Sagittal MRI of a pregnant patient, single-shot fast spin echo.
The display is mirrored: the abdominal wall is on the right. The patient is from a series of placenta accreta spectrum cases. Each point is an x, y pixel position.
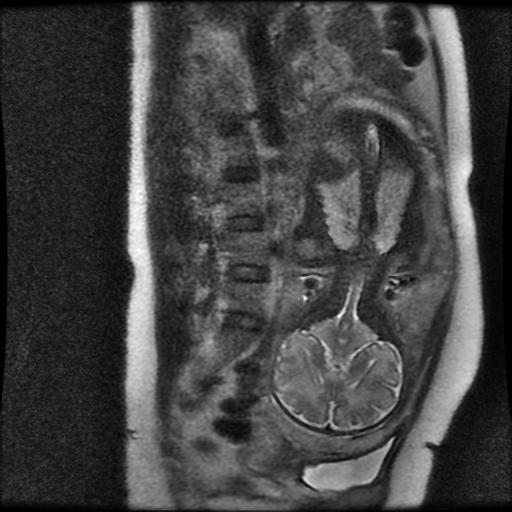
Position of the maternal vertebral body: (230, 126).
Position of the fetal trunk: (344, 194).
Position of the placenta: (435, 251).
Position of the fetal brain: (343, 339).
Position of the rectum or sigmoid colon: (235, 425).
Position of the cervix: (287, 455).
Position of the maternal bladder: (323, 478).